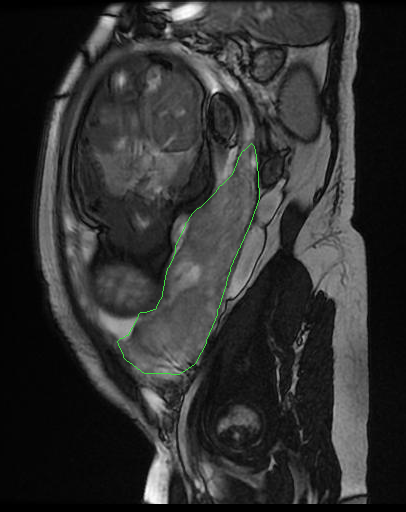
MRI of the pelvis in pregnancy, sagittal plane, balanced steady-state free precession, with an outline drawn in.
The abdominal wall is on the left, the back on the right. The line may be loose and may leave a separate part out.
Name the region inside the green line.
The region of interest for placenta accreta. It is at most about 25% as thick as it is long. It fills about 6% of the picture.